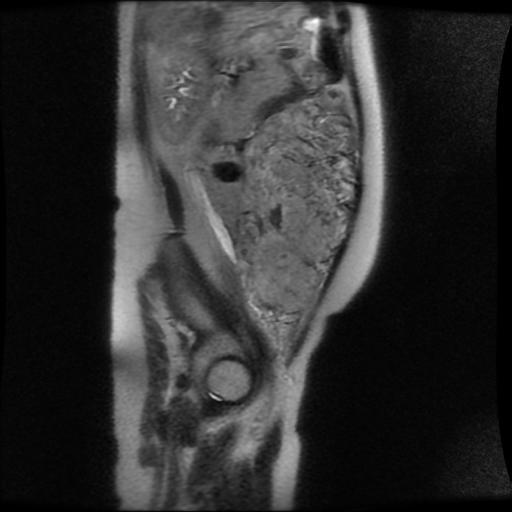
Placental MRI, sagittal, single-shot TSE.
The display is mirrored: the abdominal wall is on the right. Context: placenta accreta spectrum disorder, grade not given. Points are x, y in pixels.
Maternal liver: (238, 31).
Iliopsoas muscle: (197, 234).
Placenta: (279, 250).
Hip or thigh muscle: (210, 474).